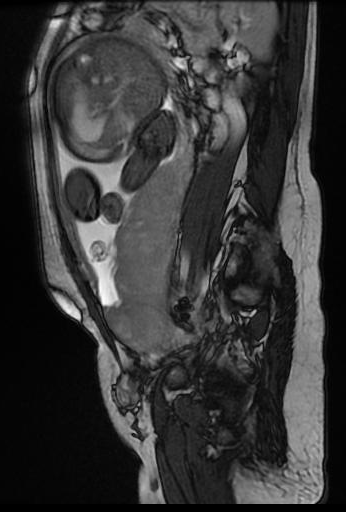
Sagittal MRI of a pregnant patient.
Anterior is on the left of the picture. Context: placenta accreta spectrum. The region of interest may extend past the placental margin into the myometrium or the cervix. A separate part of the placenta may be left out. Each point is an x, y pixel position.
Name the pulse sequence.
BTFE (balanced gradient echo).
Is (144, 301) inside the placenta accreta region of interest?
Yes.
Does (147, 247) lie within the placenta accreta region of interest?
Yes, it lies within the region.
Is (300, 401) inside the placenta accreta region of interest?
No, it is outside.